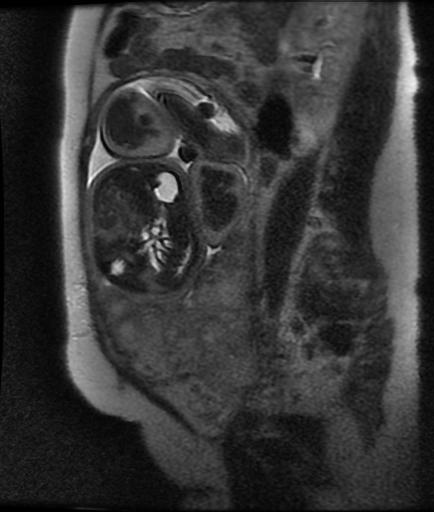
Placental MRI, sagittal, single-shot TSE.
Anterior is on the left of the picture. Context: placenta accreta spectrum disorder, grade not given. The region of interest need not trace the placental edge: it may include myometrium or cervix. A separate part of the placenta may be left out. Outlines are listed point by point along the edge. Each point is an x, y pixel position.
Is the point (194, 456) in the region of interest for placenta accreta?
No, it lies outside the region.
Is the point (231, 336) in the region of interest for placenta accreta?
Yes, it lies within the region.
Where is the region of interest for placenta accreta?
Region of interest for placenta accreta: outline 257,208 251,242 267,332 263,378 248,398 236,400 206,400 187,381 145,382 119,360 104,325 101,285 140,304 175,306.